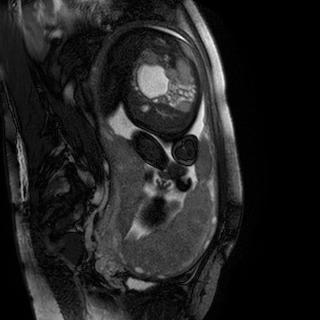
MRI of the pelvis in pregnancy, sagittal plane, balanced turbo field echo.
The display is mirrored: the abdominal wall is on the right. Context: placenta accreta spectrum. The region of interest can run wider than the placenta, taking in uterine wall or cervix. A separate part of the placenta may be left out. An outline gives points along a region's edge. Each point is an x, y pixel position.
Position of the region of interest for placenta accreta: outline 207,125 200,143 199,180 185,207 170,220 169,231 159,231 136,243 122,239 139,203 144,165 129,142 98,130 110,182 96,229 103,256 154,281 186,271 203,254 216,230 218,208 214,137.
- From top to bottom the region covers roughly 50% of the picture.